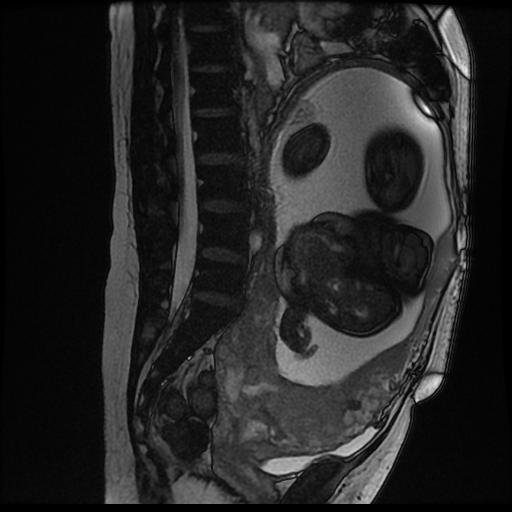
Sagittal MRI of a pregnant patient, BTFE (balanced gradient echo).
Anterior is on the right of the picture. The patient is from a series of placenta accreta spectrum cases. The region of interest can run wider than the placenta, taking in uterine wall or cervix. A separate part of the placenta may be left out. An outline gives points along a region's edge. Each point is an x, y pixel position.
Position of the placental region of interest: outline 454,229 440,237 418,324 395,346 323,387 279,376 272,359 273,242 260,250 245,302 215,348 211,443 218,472 333,449 384,412 413,369 449,284 457,257.
The region spans about 45% of the picture's height. It takes up about 8% of the picture's area.